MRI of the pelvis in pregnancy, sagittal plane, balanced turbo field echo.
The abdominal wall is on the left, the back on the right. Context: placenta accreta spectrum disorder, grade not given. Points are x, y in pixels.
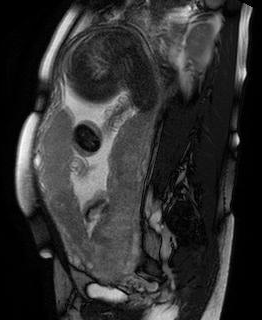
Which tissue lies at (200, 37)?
Maternal kidney.
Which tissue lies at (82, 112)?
Amniotic fluid.
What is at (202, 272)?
Gluteal muscle.
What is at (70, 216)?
Placenta.